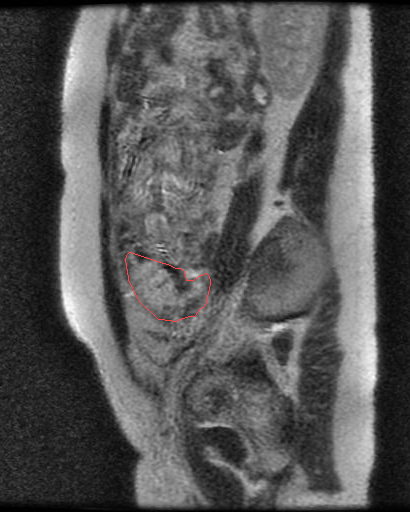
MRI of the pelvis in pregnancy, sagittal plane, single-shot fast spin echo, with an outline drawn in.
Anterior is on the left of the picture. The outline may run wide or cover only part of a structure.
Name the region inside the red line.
The placental region of interest. It fills about 2% of the picture.